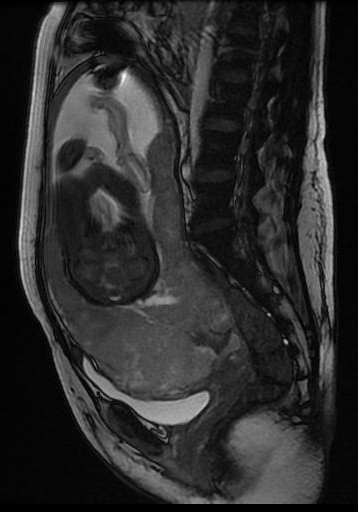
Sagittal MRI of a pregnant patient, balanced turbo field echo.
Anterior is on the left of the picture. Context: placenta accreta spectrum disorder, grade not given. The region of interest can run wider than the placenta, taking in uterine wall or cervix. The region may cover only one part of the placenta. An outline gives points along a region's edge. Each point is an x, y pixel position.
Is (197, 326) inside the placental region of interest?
Yes, it lies within the region.
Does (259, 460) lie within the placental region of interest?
No, it lies outside the region.
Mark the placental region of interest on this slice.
Placental region of interest: outline 175,127 187,240 242,330 252,375 228,393 210,387 181,399 143,401 113,386 60,318 47,279 47,219 54,221 64,271 88,302 145,305 160,290 166,266 151,146.